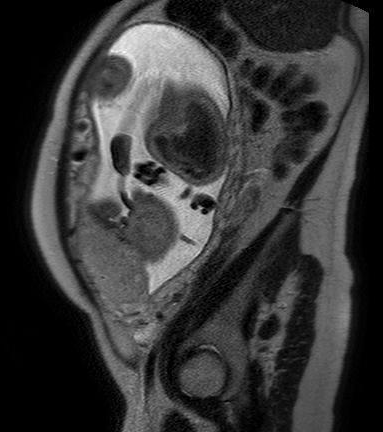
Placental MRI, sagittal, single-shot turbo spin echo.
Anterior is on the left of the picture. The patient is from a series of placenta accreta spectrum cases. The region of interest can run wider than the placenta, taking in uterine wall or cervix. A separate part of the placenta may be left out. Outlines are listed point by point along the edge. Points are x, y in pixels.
Region of interest for placenta accreta: outline 77,209 137,254 145,271 144,318 129,321 115,315 79,272 69,232.
From top to bottom the region covers roughly 25% of the picture.